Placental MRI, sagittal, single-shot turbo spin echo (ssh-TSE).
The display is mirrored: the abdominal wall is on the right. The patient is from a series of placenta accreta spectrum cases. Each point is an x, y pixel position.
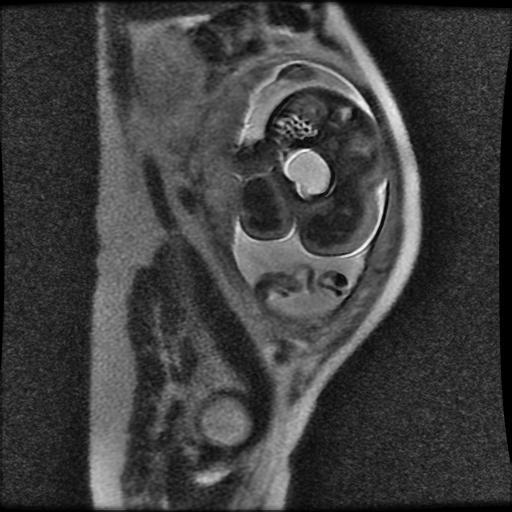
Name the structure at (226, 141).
Myometrium.
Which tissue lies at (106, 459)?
Subcutaneous fat.
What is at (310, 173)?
Fetal trunk.